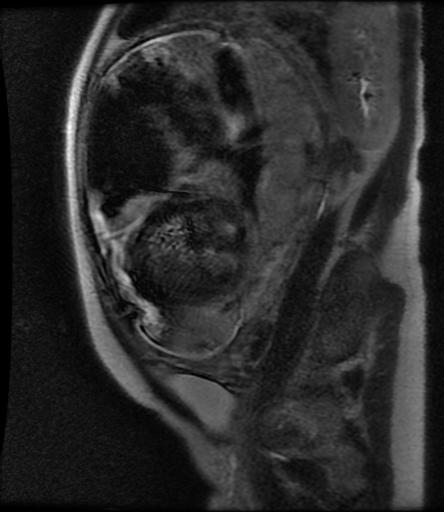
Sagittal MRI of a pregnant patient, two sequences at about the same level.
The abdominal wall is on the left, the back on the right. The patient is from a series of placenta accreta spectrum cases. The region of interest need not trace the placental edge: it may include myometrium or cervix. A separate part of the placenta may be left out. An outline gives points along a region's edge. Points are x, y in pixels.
Image 1, single-shot turbo spin echo: placental region of interest, outline (251, 33) (270, 36) (299, 67) (317, 100) (326, 144) (312, 218) (273, 308) (256, 370) (243, 382) (229, 384) (195, 375) (195, 365) (226, 351) (238, 338) (260, 266) (263, 211) (259, 186) (268, 144) (265, 102) (249, 49).
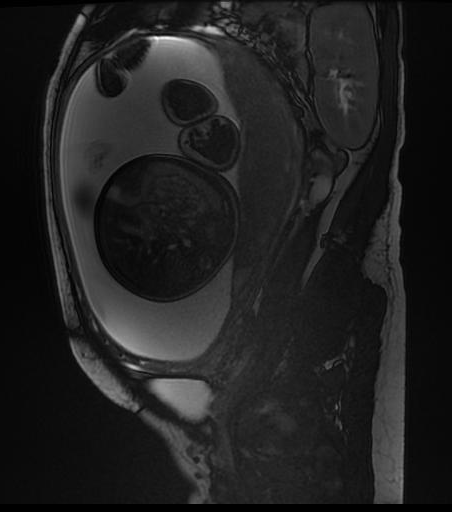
Image 2, balanced turbo field echo: region of interest, outline (215, 37) (250, 49) (273, 72) (301, 126) (307, 160) (295, 212) (248, 313) (239, 322) (241, 355) (227, 384) (188, 373) (214, 346) (230, 314) (234, 251) (242, 226) (240, 169) (246, 137) (224, 62) (208, 40).